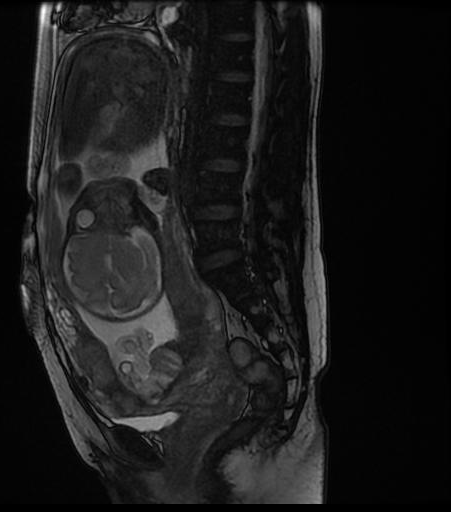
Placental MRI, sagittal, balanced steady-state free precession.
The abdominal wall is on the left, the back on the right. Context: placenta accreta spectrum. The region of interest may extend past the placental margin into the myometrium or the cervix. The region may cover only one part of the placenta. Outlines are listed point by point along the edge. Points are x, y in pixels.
Position of the placenta accreta region of interest: outline (52, 193) (63, 287) (121, 384) (134, 394) (156, 363) (154, 352) (176, 336) (162, 246) (162, 208) (172, 198) (193, 262) (225, 313) (241, 381) (232, 410) (165, 409) (110, 420) (79, 390) (52, 318) (46, 278) (42, 209).
- The region fills about 8% of the picture.